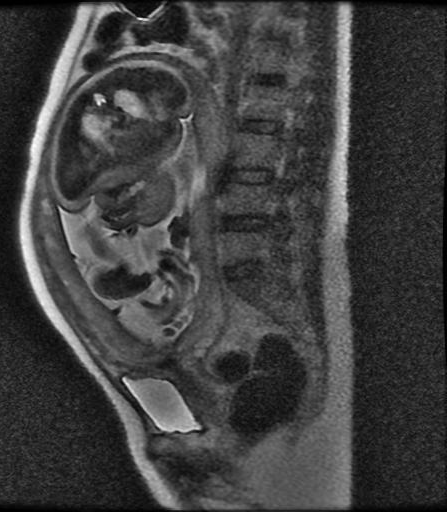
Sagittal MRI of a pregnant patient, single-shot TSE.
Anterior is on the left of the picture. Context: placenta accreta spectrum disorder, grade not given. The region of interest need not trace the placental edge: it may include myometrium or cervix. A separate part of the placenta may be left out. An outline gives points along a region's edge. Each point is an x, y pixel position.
{"placenta accreta region of interest": "outline 44,184 74,263 96,300 140,344 153,350 178,344 193,323 202,284 192,225 208,199 215,275 224,310 221,330 202,353 200,368 224,384 217,410 193,414 170,378 116,363 99,350 65,308 35,248 34,204"}
The region fills about 5% of the picture.